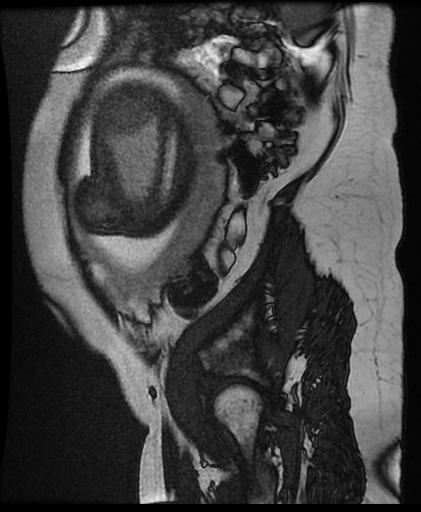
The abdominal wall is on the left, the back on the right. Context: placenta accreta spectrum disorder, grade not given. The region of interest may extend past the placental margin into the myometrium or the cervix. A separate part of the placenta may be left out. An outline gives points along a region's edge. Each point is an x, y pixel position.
Sagittal MRI of a pregnant patient, BTFE (balanced gradient echo), slices from one side toward the other.
Image 1: region of interest for placenta accreta, outline (189, 85) (207, 101) (212, 113) (214, 151) (223, 181) (220, 199) (213, 217) (183, 260) (181, 271) (163, 279) (158, 294) (152, 299) (139, 305) (125, 305) (107, 292) (95, 275) (77, 225) (104, 260) (137, 270) (160, 261) (185, 215) (198, 163) (198, 135) (188, 109).
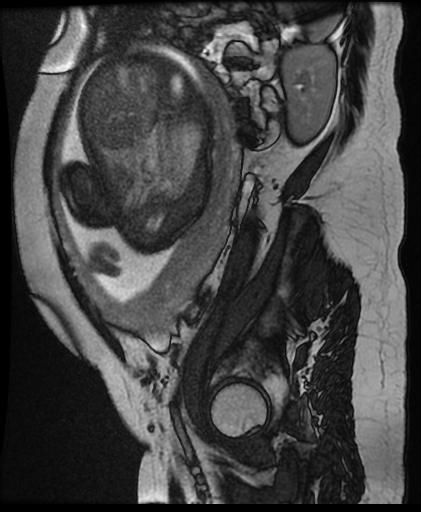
Image 2: region of interest, outline (202, 64) (224, 94) (232, 124) (237, 182) (231, 213) (219, 252) (193, 291) (179, 320) (166, 331) (132, 332) (111, 322) (97, 310) (71, 267) (56, 202) (62, 204) (69, 234) (83, 263) (112, 300) (124, 304) (151, 283) (170, 259) (181, 237) (202, 219) (211, 189) (216, 120) (213, 100) (204, 83).
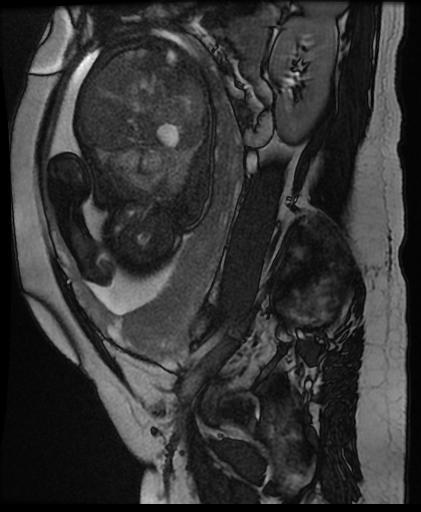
Image 3: region of interest, outline (224, 93) (238, 127) (245, 168) (238, 200) (219, 265) (190, 327) (185, 349) (174, 362) (152, 363) (113, 343) (81, 304) (57, 256) (55, 228) (82, 281) (117, 317) (153, 298) (214, 200).
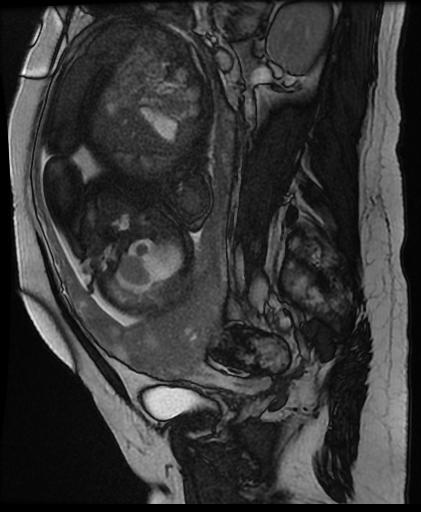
Image 4: region of interest, outline (224, 103) (234, 113) (233, 174) (224, 227) (225, 292) (218, 326) (205, 347) (201, 368) (164, 382) (102, 351) (78, 320) (60, 281) (38, 207) (102, 317) (126, 328) (144, 325) (180, 305) (193, 277) (197, 245) (214, 193) (215, 137).
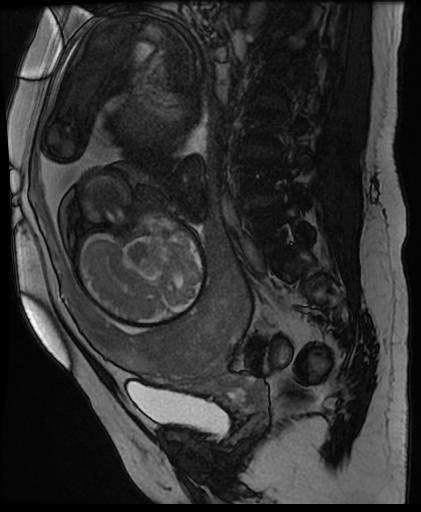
Image 5: region of interest, outline (36, 157) (48, 223) (69, 285) (108, 322) (132, 335) (185, 319) (202, 300) (210, 275) (206, 219) (215, 191) (219, 218) (250, 304) (230, 360) (236, 372) (263, 378) (258, 406) (239, 418) (192, 393) (146, 382) (93, 343) (63, 299) (59, 271) (37, 216) (33, 202).
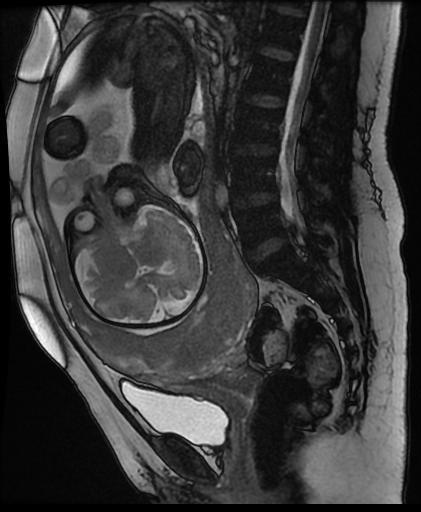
Image 6: region of interest, outline (32, 172) (83, 306) (104, 324) (137, 335) (167, 330) (190, 308) (203, 287) (209, 262) (198, 197) (209, 183) (255, 279) (254, 310) (241, 350) (248, 369) (258, 378) (243, 414) (231, 419) (210, 400) (140, 381) (101, 358) (62, 303) (36, 218).
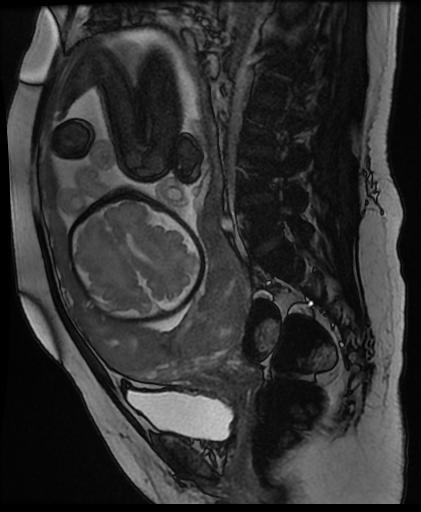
Image 7: region of interest, outline (212, 109) (222, 170) (223, 241) (250, 290) (230, 352) (235, 360) (265, 374) (253, 389) (229, 403) (124, 374) (97, 352) (65, 304) (40, 194) (41, 156) (47, 150) (58, 180) (72, 272) (84, 295) (105, 318) (168, 332) (206, 273) (199, 205) (211, 168) (207, 122).
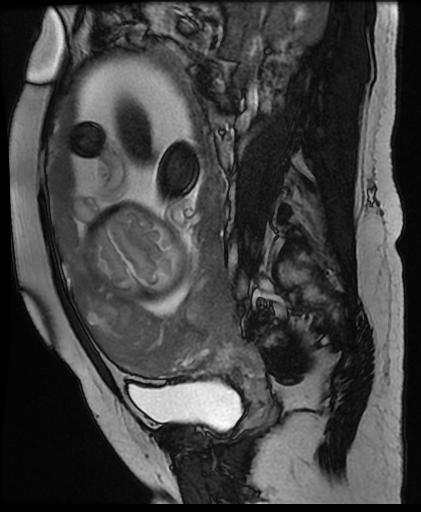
Image 8: region of interest, outline (69, 93) (74, 100) (67, 123) (70, 206) (86, 269) (114, 299) (158, 319) (173, 318) (196, 285) (199, 256) (194, 196) (210, 126) (214, 158) (227, 175) (224, 228) (234, 313) (263, 358) (263, 370) (247, 388) (234, 389) (219, 376) (194, 380) (183, 375) (148, 376) (128, 371) (100, 347) (75, 304) (57, 256) (44, 160) (52, 125).
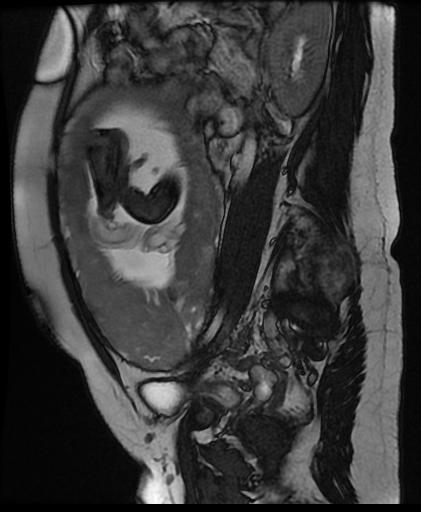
Image 9: region of interest, outline (82, 106) (87, 231) (100, 258) (135, 287) (159, 291) (169, 281) (184, 236) (186, 174) (174, 124) (183, 116) (221, 187) (216, 264) (200, 331) (167, 372) (140, 369) (112, 348) (90, 315) (71, 263) (59, 216) (58, 159) (62, 134).
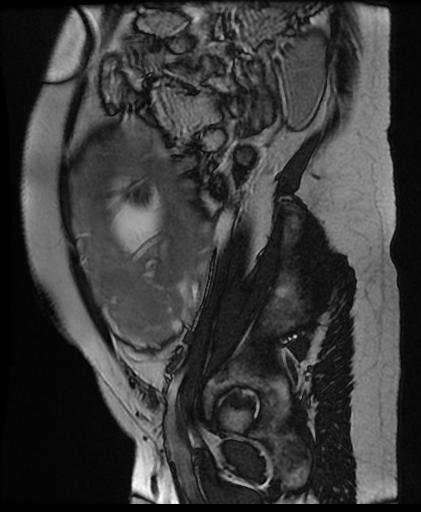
Image 10: region of interest, outline (117, 130) (126, 134) (127, 154) (105, 188) (121, 245) (134, 258) (151, 261) (166, 223) (164, 197) (142, 150) (156, 133) (211, 232) (211, 267) (196, 307) (176, 338) (147, 350) (126, 348) (98, 312) (70, 196) (78, 160).